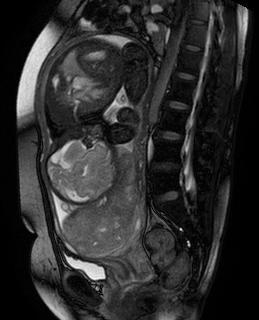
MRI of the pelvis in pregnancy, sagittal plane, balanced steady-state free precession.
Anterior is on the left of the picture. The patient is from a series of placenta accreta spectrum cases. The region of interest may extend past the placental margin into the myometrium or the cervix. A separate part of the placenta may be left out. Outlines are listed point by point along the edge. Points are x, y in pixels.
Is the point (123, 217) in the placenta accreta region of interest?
Yes.
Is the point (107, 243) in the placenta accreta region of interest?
Yes, it lies within the region.
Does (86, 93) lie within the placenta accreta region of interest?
No.
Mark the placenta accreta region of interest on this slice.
Placenta accreta region of interest: outline 140,148 145,151 147,175 142,241 156,274 139,285 119,286 106,267 66,249 63,230 72,213 96,208 111,196 121,176 119,153.